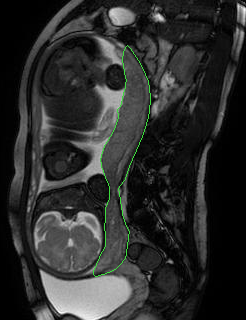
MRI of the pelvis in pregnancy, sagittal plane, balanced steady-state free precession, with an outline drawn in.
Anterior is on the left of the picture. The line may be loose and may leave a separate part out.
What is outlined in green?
The region of interest for placenta accreta. It fills about 6% of the picture.